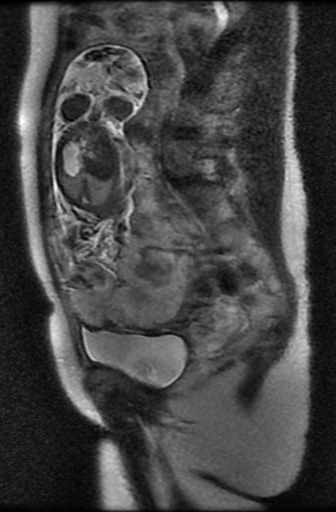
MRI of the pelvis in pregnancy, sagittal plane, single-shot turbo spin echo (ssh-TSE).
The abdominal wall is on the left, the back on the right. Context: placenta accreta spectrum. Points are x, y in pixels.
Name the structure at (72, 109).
Fetal limb.
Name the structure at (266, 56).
Paraspinal muscle.
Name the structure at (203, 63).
Iliopsoas muscle.
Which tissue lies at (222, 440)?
Subcutaneous fat.
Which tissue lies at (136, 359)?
Maternal bladder.